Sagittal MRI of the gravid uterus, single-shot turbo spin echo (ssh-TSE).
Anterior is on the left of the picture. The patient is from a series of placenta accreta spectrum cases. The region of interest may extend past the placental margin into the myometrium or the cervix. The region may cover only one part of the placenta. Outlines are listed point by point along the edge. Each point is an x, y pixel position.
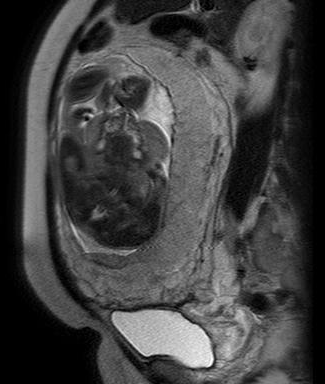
The placenta accreta region of interest spans about 70% of the picture's height.
{"placenta accreta region of interest": "outline 138,45 159,45 183,55 226,108 231,147 210,238 234,260 234,293 217,311 107,307 79,293 59,250 57,203 85,253 128,256 164,226 175,115 171,93 162,81 121,48"}